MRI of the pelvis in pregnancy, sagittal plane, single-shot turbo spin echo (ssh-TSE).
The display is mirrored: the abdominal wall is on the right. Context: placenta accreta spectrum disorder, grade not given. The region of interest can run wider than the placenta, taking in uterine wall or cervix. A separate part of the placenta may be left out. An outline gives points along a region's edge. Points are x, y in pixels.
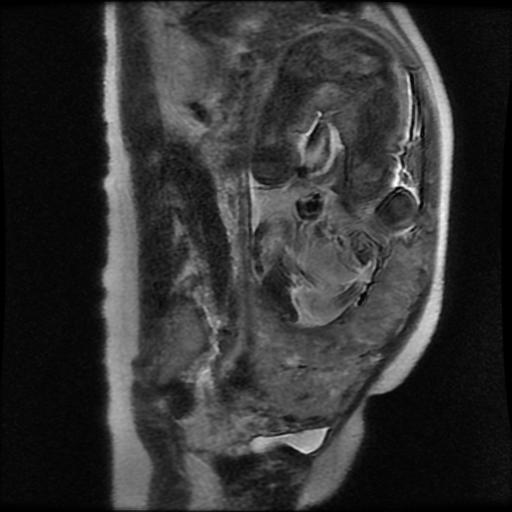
- The placenta accreta region of interest takes up about 7% of the picture's area.
Position of the placenta accreta region of interest: outline (419, 226) (410, 245) (395, 244) (363, 300) (324, 326) (299, 329) (275, 315) (252, 280) (246, 377) (258, 407) (278, 418) (321, 417) (354, 393) (407, 331) (425, 287) (433, 244).